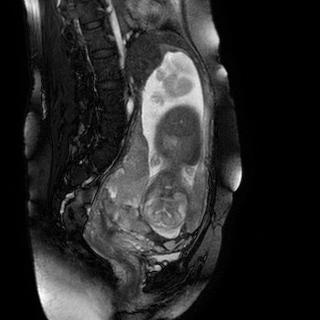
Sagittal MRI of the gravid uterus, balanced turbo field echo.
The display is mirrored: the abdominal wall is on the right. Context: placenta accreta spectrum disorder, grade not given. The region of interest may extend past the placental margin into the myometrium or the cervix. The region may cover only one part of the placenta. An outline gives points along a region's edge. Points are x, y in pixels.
The placenta accreta region of interest takes up about 7% of the picture's area. From top to bottom the region covers roughly 45% of the picture.
Placenta accreta region of interest: outline (139, 108) (134, 112) (117, 159) (101, 177) (85, 223) (87, 239) (105, 255) (116, 259) (128, 255) (130, 251) (158, 254) (185, 249) (193, 242) (207, 208) (208, 166) (207, 161) (204, 161) (197, 165) (193, 207) (177, 238) (167, 239) (152, 230) (141, 218) (137, 202) (148, 178) (148, 151) (147, 142) (140, 133) (142, 124).